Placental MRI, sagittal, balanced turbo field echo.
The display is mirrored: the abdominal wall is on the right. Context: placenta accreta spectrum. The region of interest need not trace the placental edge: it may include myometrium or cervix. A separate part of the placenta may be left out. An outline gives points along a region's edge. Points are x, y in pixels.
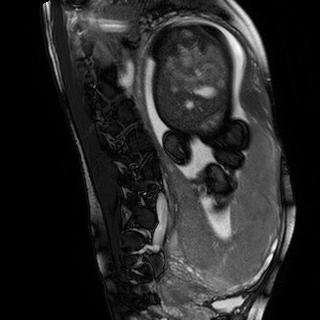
Region of interest for placenta accreta: outline 247,113 254,137 241,168 233,231 224,241 216,241 208,232 191,190 158,148 173,201 164,247 167,267 161,278 165,297 175,305 209,303 244,293 261,277 276,249 280,230 278,145.
The region spans about 60% of the picture's height. It fills about 12% of the picture.